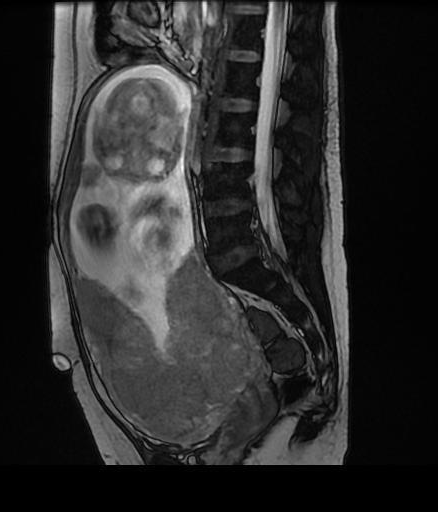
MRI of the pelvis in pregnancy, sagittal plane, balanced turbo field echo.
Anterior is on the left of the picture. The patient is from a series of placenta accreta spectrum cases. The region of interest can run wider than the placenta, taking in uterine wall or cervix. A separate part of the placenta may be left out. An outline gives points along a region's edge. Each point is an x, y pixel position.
Placental region of interest: outline 201,245 245,311 274,402 258,434 220,449 218,431 186,448 161,442 126,420 91,356 72,285 79,277 105,289 144,320 161,353 172,359 166,291.
- The region takes up about 11% of the picture's area.
- At its thickest the region measures about 40% of its long extent.